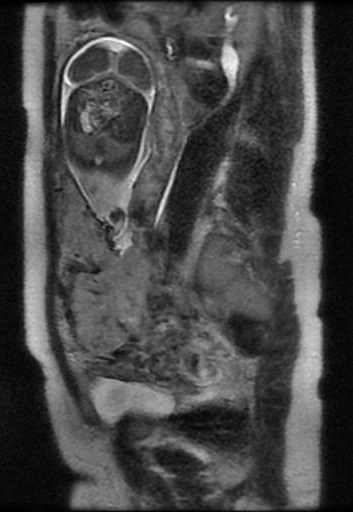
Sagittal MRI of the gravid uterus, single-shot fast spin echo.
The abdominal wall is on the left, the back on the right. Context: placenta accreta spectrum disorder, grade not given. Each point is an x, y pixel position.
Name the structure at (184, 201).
Iliopsoas muscle.
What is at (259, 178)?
Paraspinal muscle.
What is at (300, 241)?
Subcutaneous fat.
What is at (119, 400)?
Maternal bladder.
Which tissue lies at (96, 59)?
Fetal brain.